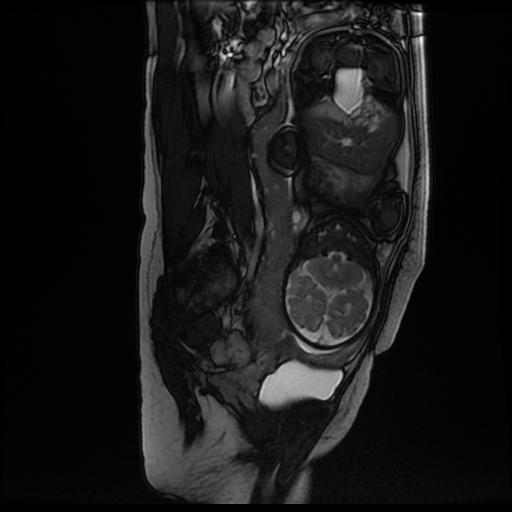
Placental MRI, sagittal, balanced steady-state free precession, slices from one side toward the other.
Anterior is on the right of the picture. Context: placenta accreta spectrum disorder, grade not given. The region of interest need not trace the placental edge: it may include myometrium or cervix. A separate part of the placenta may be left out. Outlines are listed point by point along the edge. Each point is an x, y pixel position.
Image 1: placenta accreta region of interest, outline 284,87 262,114 253,132 267,222 253,295 254,355 239,368 224,372 231,382 251,389 282,361 294,355 319,366 342,366 353,359 361,347 308,354 294,342 281,314 278,288 292,246 288,194 285,180 265,164 264,143 268,131 286,117.
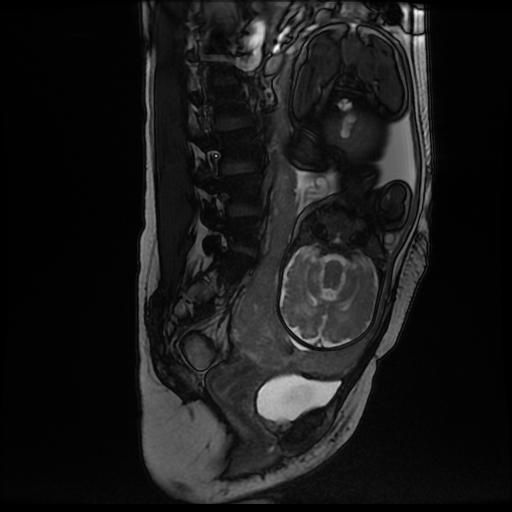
Image 2: region of interest, outline 278,158 268,193 268,226 260,259 233,302 228,334 234,348 207,376 221,403 232,407 251,398 259,383 280,373 335,378 348,372 374,331 366,341 340,351 303,351 284,340 272,304 273,266 294,220 297,186 293,168.
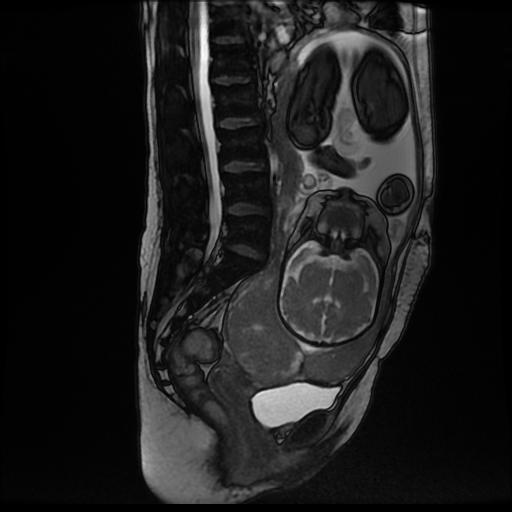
Image 3: region of interest, outline 290,64 274,88 271,141 278,149 279,171 271,252 266,266 240,283 232,296 223,322 221,356 208,376 211,390 223,404 236,404 265,386 297,380 334,385 349,378 368,355 385,309 381,305 377,322 362,338 310,356 299,349 275,317 276,272 301,165 287,139.
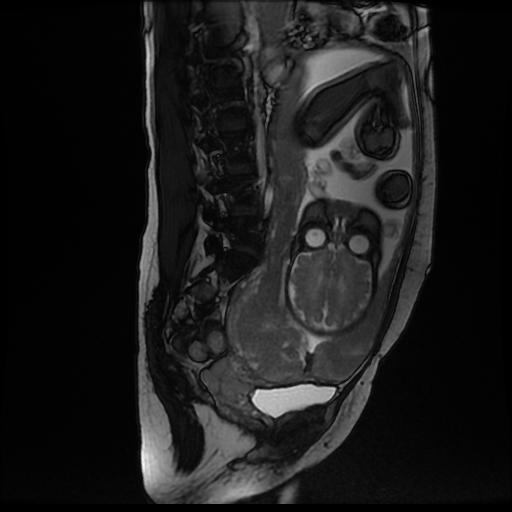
Image 4: region of interest, outline 299,65 279,88 274,102 268,165 275,193 267,249 259,264 232,289 227,320 229,352 199,376 221,402 236,401 245,392 262,387 345,381 374,343 386,313 392,262 364,322 314,351 304,350 305,335 277,306 281,266 292,240 306,177 299,148 288,134.
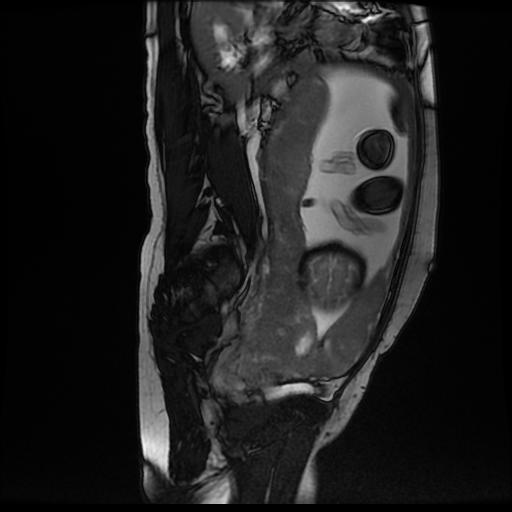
Image 5: region of interest, outline 314,73 297,76 264,138 261,163 271,236 245,296 237,335 219,350 212,367 217,388 226,397 246,396 251,386 264,382 343,375 361,362 384,306 385,267 317,343 315,322 294,281 305,245 297,208 308,171 307,152 326,107 325,84.
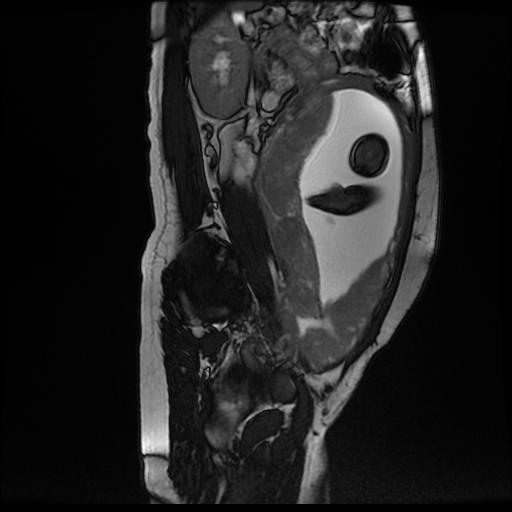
Image 6: region of interest, outline 319,86 293,95 278,114 259,151 259,172 252,182 283,290 285,341 293,361 315,371 336,362 369,329 397,255 391,251 368,267 351,290 321,314 315,261 297,194 297,170 328,127 331,99.
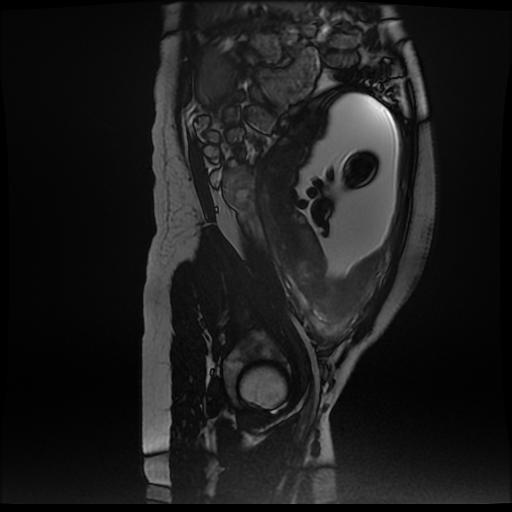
Image 7: region of interest, outline 316,103 308,103 270,149 258,192 283,285 315,345 341,338 363,317 390,263 390,247 385,243 342,280 324,281 325,266 313,231 300,213 292,210 291,202 293,172 324,126 323,108.
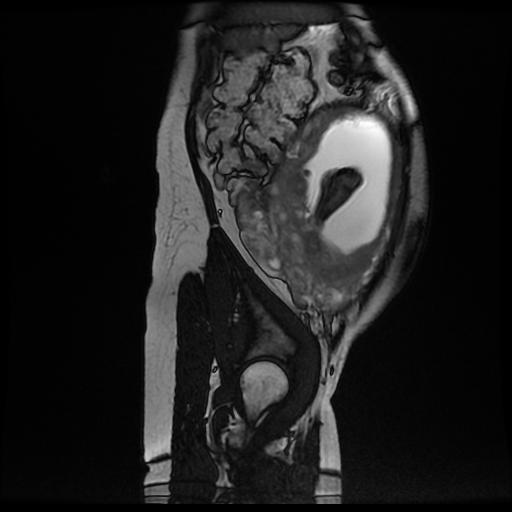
Image 8: region of interest, outline 324,110 296,131 268,178 270,231 287,280 297,305 317,314 339,310 366,286 382,262 388,242 388,223 371,250 365,247 344,254 321,239 324,249 311,254 302,245 302,183 296,170 337,114.
The region is largest on image 5.